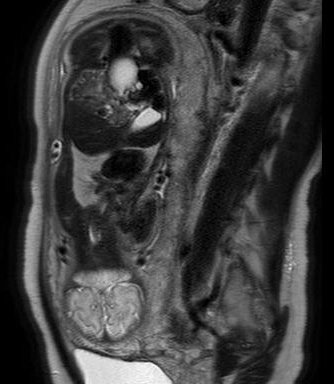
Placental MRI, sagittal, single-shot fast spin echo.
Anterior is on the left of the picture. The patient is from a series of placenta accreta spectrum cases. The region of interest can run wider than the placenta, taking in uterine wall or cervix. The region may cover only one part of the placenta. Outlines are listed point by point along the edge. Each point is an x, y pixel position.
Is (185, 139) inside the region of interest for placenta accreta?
Yes.
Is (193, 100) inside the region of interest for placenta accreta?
Yes, it is inside.
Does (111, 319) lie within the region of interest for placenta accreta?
No.
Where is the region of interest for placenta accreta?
Region of interest for placenta accreta: outline 162,7 182,17 201,40 207,75 207,112 180,221 167,332 157,351 135,357 112,356 98,352 135,335 148,316 148,294 142,270 156,246 161,227 162,197 168,179 172,118 182,72 182,45 156,13.